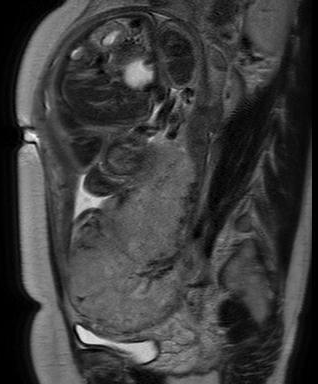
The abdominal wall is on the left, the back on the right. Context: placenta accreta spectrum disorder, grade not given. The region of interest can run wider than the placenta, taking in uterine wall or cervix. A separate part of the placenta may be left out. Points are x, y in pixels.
Placental MRI, sagittal, single-shot turbo spin echo.
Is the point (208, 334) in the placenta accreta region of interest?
No, it is outside.
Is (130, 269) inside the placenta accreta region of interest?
Yes.
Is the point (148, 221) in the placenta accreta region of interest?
Yes, it lies within the region.